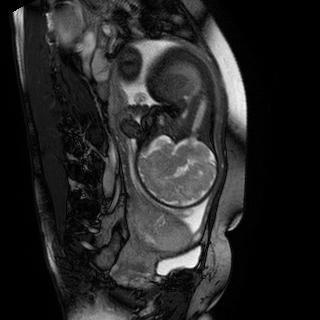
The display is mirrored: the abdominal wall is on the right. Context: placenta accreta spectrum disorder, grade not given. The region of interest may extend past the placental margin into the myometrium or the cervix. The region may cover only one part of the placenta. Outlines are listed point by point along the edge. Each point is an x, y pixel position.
MRI of the pelvis in pregnancy, sagittal plane, balanced steady-state free precession.
The placenta accreta region of interest is at most about 40% as thick as it is long. It fills about 3% of the picture.
Position of the placenta accreta region of interest: outline 123,167 129,236 140,246 158,253 173,253 195,246 186,225 173,213 143,199 132,186.